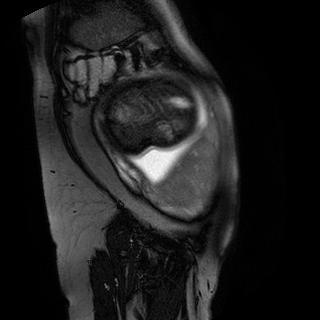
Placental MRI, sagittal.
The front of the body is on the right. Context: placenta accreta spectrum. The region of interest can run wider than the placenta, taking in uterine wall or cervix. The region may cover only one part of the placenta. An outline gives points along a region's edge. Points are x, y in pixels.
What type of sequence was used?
Balanced turbo field echo.
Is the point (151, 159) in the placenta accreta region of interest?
No, it is outside.
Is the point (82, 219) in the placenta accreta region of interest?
No, it lies outside the region.
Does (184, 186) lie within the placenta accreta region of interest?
Yes.
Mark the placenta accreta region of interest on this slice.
Placenta accreta region of interest: outline (213, 122) (169, 175) (159, 183) (143, 178) (145, 195) (161, 212) (180, 219) (194, 217) (208, 201) (220, 149) (219, 129).